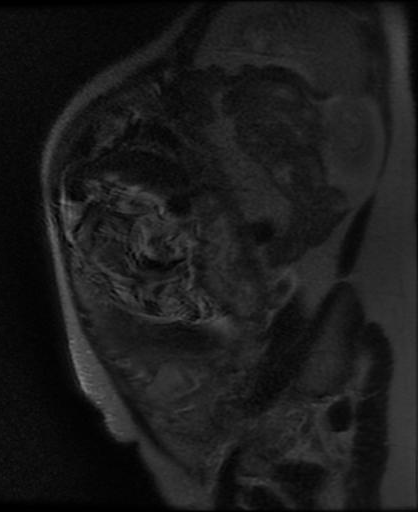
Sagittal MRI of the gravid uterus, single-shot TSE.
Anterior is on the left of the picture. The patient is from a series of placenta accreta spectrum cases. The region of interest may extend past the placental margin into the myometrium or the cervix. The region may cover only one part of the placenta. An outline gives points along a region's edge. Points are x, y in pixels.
Position of the region of interest for placenta accreta: outline (210, 192) (224, 196) (256, 262) (266, 303) (264, 348) (253, 395) (239, 418) (213, 431) (184, 430) (130, 399) (103, 362) (67, 254) (106, 278) (136, 312) (209, 330) (231, 343) (237, 320) (200, 272).
From top to bottom the region covers roughly 45% of the picture.